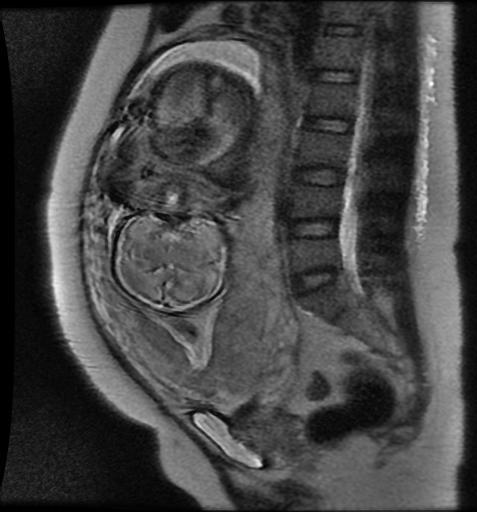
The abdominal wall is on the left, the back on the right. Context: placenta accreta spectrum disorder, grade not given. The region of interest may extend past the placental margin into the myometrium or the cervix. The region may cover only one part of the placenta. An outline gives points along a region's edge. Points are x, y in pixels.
Placental MRI, sagittal.
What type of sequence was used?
Single-shot fast spin echo.
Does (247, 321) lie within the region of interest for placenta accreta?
Yes, it is inside.
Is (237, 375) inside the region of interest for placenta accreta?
Yes, it lies within the region.
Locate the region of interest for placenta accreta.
Region of interest for placenta accreta: outline (265, 185) (271, 186) (281, 268) (299, 343) (295, 372) (277, 399) (294, 415) (298, 430) (286, 451) (269, 454) (255, 453) (236, 440) (230, 426) (217, 414) (186, 398) (127, 347) (108, 319) (104, 287) (106, 273) (124, 299) (159, 326) (191, 366) (205, 369) (214, 352) (219, 303) (231, 278) (232, 217) (238, 203).